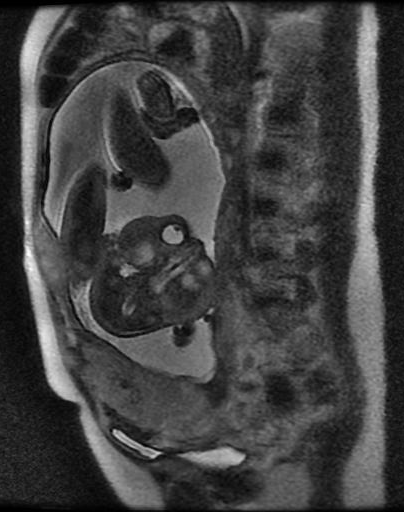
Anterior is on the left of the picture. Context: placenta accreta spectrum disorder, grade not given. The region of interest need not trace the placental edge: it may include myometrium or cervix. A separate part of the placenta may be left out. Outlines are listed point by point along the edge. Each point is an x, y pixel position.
Sagittal MRI of the gravid uterus, single-shot turbo spin echo (ssh-TSE).
Placenta accreta region of interest: outline 230,182 247,289 263,327 270,433 255,451 230,442 162,450 126,437 100,408 82,372 73,324 166,377 200,384 221,376 217,232.
The region spans about 55% of the picture's height. It fills about 10% of the picture.